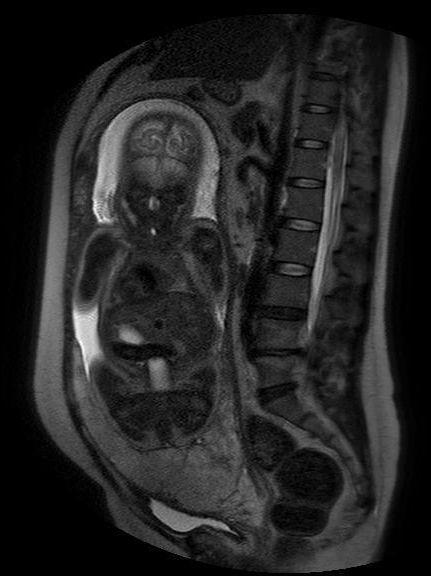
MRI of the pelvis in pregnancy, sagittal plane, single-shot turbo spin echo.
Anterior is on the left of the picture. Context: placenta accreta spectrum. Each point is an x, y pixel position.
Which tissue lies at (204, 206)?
Amniotic fluid.
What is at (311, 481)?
Rectum or sigmoid colon.
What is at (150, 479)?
Placenta.
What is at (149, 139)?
Fetal brain.